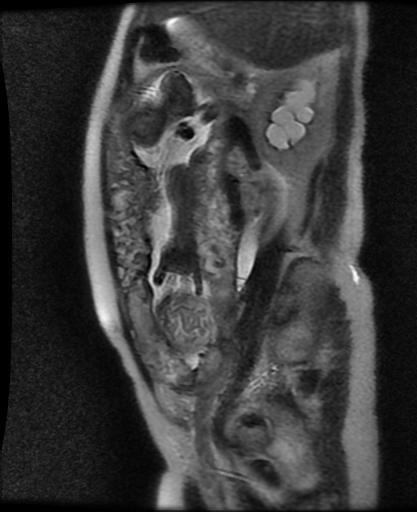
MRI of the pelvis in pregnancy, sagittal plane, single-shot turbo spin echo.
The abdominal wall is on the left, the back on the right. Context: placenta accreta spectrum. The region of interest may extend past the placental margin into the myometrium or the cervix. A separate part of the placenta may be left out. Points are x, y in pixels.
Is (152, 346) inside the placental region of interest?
Yes.
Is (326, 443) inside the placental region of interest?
No.
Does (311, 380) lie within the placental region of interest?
No.